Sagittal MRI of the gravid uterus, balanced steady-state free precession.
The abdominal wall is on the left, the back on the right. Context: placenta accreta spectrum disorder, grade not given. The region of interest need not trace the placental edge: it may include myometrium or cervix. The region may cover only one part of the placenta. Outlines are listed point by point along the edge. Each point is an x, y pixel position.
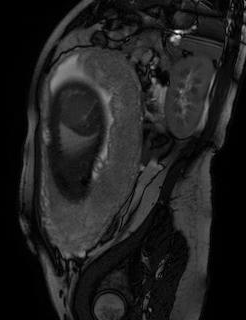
Placental region of interest: outline 89,45 107,46 121,53 137,76 142,117 141,166 133,192 112,217 95,245 87,249 82,257 72,258 62,255 51,243 42,226 41,143 45,147 46,167 55,192 73,203 83,202 96,185 109,158 110,132 115,122 111,111 113,95 88,76 77,58 81,46.
The region takes up about 12% of the picture's area.